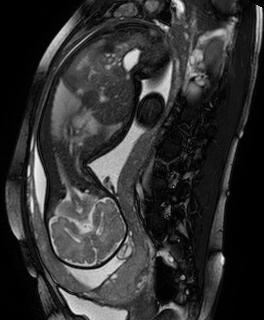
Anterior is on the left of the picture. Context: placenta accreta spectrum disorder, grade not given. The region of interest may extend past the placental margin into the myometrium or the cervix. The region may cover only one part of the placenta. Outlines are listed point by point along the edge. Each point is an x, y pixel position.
Placental MRI, sagittal, BTFE (balanced gradient echo).
- The placenta accreta region of interest fills about 7% of the picture.
Placenta accreta region of interest: outline (159, 125) (143, 157) (133, 200) (152, 246) (154, 261) (150, 285) (155, 306) (154, 312) (145, 316) (128, 316) (125, 307) (105, 305) (93, 298) (83, 297) (63, 289) (54, 281) (35, 245) (32, 212) (34, 202) (50, 251) (57, 262) (80, 284) (90, 289) (100, 284) (133, 252) (135, 241) (117, 194) (118, 186) (137, 137).